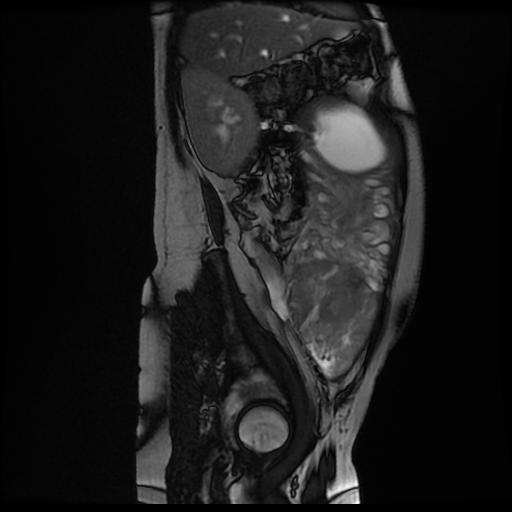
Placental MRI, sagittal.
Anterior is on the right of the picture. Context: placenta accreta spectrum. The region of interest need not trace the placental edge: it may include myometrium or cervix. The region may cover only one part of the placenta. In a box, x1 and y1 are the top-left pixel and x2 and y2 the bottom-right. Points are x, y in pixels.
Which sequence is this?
BTFE (balanced gradient echo).
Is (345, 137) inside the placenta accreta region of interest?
No, it is outside.
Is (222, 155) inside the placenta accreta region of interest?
No, it is outside.
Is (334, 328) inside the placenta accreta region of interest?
Yes.
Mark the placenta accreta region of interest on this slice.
Placenta accreta region of interest: box x1=286 y1=258 x2=378 y2=378.